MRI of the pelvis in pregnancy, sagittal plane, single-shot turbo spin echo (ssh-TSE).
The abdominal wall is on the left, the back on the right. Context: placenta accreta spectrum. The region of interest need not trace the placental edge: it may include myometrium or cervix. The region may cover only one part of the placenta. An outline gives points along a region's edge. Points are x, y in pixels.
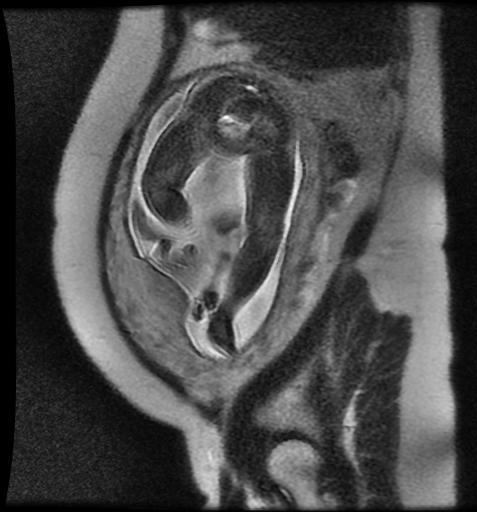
The placenta accreta region of interest takes up about 6% of the picture's area. It spans about 45% of the picture's height.
{"placenta accreta region of interest": "outline 308,149 322,185 307,235 286,342 271,362 238,384 213,387 169,372 141,347 124,322 107,276 105,227 123,186 125,241 141,260 183,289 186,333 203,355 213,360 235,359 258,335 279,289 286,237"}